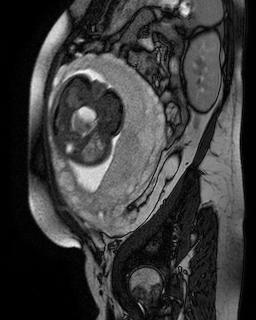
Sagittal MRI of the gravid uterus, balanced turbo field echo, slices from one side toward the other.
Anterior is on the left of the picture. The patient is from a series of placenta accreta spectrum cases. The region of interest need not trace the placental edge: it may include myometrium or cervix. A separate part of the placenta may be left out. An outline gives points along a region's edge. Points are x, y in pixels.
Image 1: region of interest for placenta accreta, outline (108, 52) (131, 66) (157, 93) (163, 109) (165, 143) (144, 190) (106, 223) (86, 224) (61, 197) (78, 189) (94, 193) (117, 148) (127, 112) (124, 96) (95, 67) (82, 67) (87, 56).
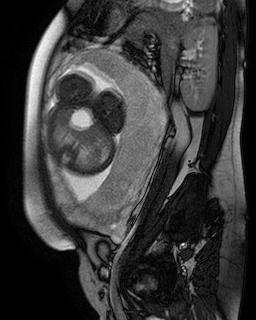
Image 2: region of interest, outline (83, 48) (108, 48) (137, 65) (161, 89) (168, 120) (158, 160) (140, 201) (119, 222) (93, 229) (63, 215) (85, 204) (105, 184) (119, 148) (128, 106) (121, 87) (109, 73) (88, 62) (72, 64).
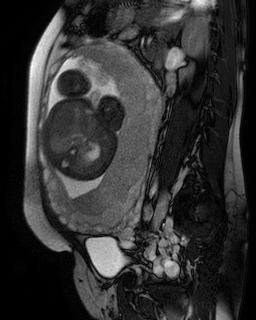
Image 3: region of interest, outline (99, 42) (120, 44) (147, 67) (159, 88) (164, 109) (149, 172) (134, 211) (124, 229) (111, 235) (83, 234) (65, 226) (51, 209) (46, 189) (51, 174) (65, 187) (67, 197) (75, 200) (89, 195) (100, 188) (116, 159) (127, 104) (118, 78) (79, 48).
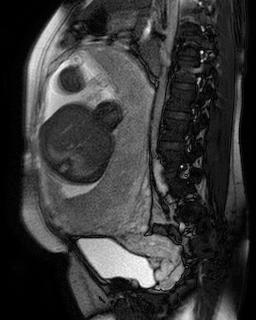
Image 4: region of interest, outline (98, 45) (136, 56) (155, 88) (149, 129) (151, 216) (144, 234) (65, 234) (51, 225) (43, 207) (41, 185) (45, 180) (54, 183) (65, 199) (89, 195) (101, 184) (114, 156) (117, 133) (125, 123) (124, 108) (111, 76) (89, 51) (90, 46).
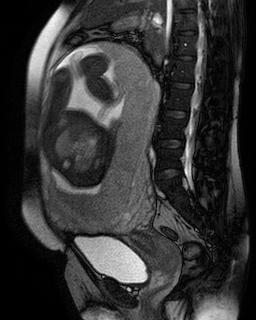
Image 5: region of interest, outline (98, 40) (118, 41) (140, 51) (158, 83) (148, 145) (155, 201) (152, 225) (180, 249) (176, 275) (150, 268) (115, 236) (63, 229) (52, 222) (44, 208) (41, 184) (45, 175) (61, 192) (96, 195) (114, 163) (126, 93) (114, 59).
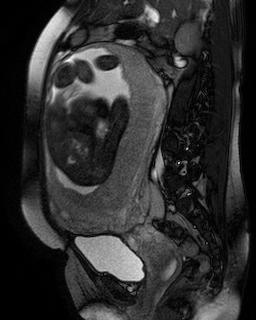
Image 6: region of interest, outline (104, 41) (137, 49) (163, 83) (166, 102) (150, 180) (163, 203) (161, 215) (153, 217) (152, 224) (176, 243) (180, 254) (177, 274) (168, 281) (151, 279) (141, 259) (119, 236) (68, 232) (48, 214) (46, 159) (62, 188) (90, 193) (111, 179) (132, 119) (131, 87) (122, 75) (122, 59).
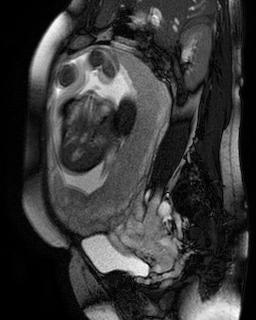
Image 7: region of interest, outline (120, 51) (149, 67) (172, 95) (168, 124) (145, 194) (145, 202) (166, 237) (159, 256) (151, 259) (141, 259) (135, 252) (122, 255) (102, 232) (85, 236) (73, 232) (54, 215) (45, 190) (49, 167) (56, 167) (64, 184) (89, 199) (104, 188) (141, 110).
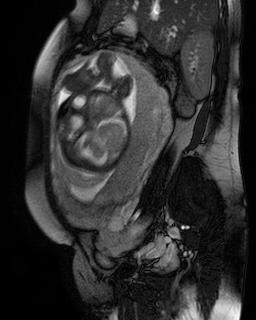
Image 8: region of interest, outline (127, 52) (140, 59) (163, 86) (174, 125) (136, 203) (136, 209) (149, 216) (145, 235) (134, 251) (112, 257) (96, 245) (96, 233) (64, 218) (53, 198) (49, 165) (52, 155) (68, 191) (81, 203) (92, 203) (106, 185) (131, 143) (137, 115) (137, 80) (124, 62).
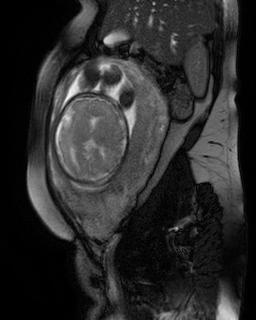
Image 9: region of interest, outline (129, 63) (154, 78) (166, 105) (168, 123) (154, 172) (138, 194) (137, 203) (114, 234) (100, 241) (89, 235) (65, 203) (73, 195) (103, 191) (127, 158) (138, 112) (134, 83) (125, 66).